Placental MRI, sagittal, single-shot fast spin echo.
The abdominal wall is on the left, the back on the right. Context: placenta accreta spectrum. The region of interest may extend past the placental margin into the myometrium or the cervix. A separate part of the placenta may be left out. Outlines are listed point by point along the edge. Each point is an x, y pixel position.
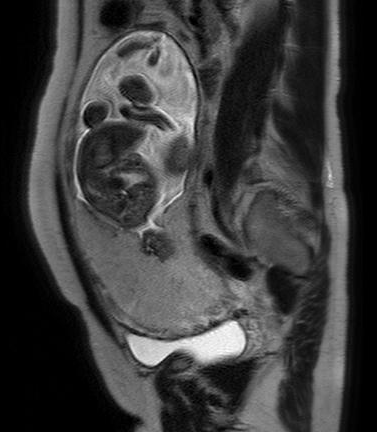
Measurements: The placental region of interest fills about 8% of the picture.
Placental region of interest: outline 194,196 194,243 229,288 236,309 202,331 163,338 140,332 113,314 93,283 76,241 78,199 90,218 128,230 144,252 163,263 174,257 177,247 165,227 166,211.